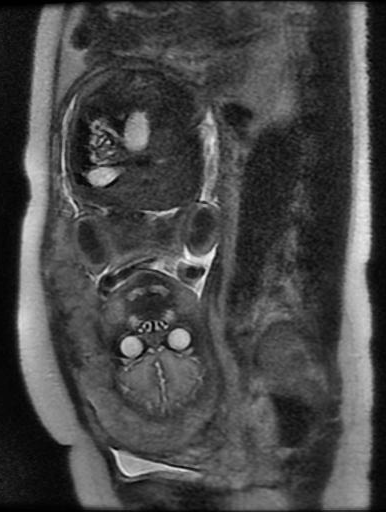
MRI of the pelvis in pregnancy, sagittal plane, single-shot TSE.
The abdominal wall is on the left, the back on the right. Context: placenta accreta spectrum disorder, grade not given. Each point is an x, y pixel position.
Fetal trunk: (111, 102), (173, 108) and (167, 180).
Fetal limb: (127, 235).
Paraspinal muscle: (321, 237).
Iliopsoas muscle: (245, 284).
Placenta: (77, 352).